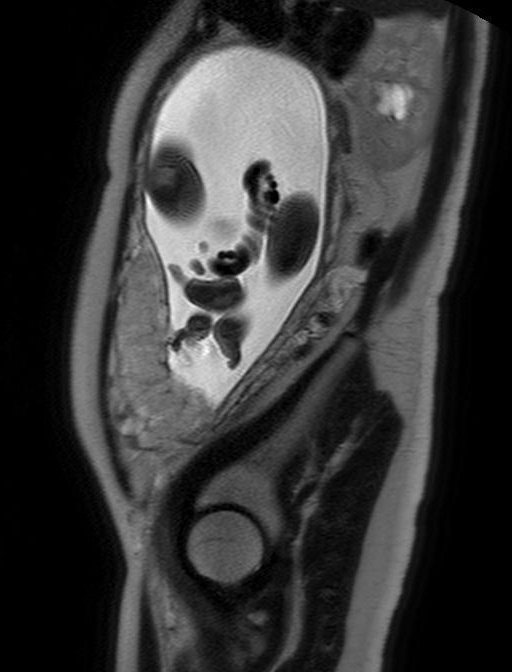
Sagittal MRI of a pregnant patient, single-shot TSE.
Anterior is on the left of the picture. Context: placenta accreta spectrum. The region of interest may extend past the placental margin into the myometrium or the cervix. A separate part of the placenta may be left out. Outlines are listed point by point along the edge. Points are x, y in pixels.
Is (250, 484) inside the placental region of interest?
No.
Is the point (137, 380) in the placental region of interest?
Yes.
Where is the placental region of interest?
Placental region of interest: outline 135,199 163,282 162,364 217,408 210,429 190,448 157,452 130,445 115,422 106,371.